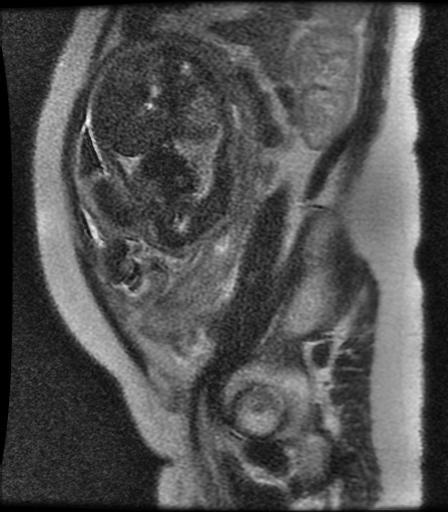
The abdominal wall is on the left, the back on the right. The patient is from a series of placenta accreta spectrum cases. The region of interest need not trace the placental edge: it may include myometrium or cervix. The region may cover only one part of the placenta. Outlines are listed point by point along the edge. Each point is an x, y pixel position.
Sagittal MRI of a pregnant patient, single-shot fast spin echo.
Region of interest for placenta accreta: outline 245,210 247,214 218,300 184,338 149,335 120,312 110,291 127,300 166,296.
At its thickest the region measures about 25% of its long extent. It takes up about 2% of the picture's area.